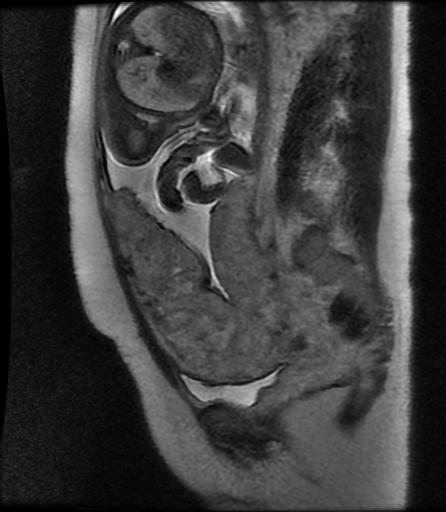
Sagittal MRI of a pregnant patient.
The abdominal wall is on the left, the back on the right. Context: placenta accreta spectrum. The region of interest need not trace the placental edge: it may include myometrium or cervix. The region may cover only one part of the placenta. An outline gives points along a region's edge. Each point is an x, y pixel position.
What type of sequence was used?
Single-shot TSE.
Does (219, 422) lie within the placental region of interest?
No.
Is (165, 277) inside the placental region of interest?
Yes, it is inside.
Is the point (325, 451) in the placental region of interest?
No, it is outside.
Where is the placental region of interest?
Placental region of interest: outline 254,175 255,230 282,287 287,351 266,375 204,384 181,369 132,292 114,245 109,200 114,193 132,193 137,207 196,258 206,290 234,305 208,229 228,190.